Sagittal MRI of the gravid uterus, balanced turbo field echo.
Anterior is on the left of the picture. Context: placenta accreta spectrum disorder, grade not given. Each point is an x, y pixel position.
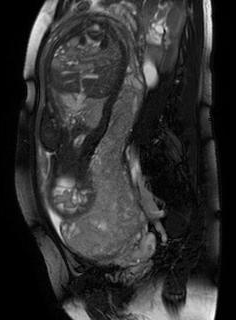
Paraspinal muscle: (190, 46).
Fetal trunk: (90, 112).
Placenta: (120, 184).
Pubic bone: (93, 285).
Subcutaneous fat: (198, 299).